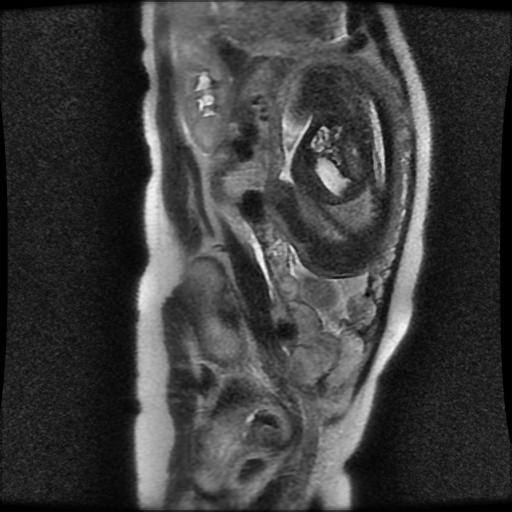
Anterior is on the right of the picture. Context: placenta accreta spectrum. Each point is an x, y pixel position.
Placental MRI, sagittal, single-shot turbo spin echo.
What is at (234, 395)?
Gluteal muscle.
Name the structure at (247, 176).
Maternal bowel.
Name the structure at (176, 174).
Paraspinal muscle.
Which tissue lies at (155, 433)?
Subcutaneous fat.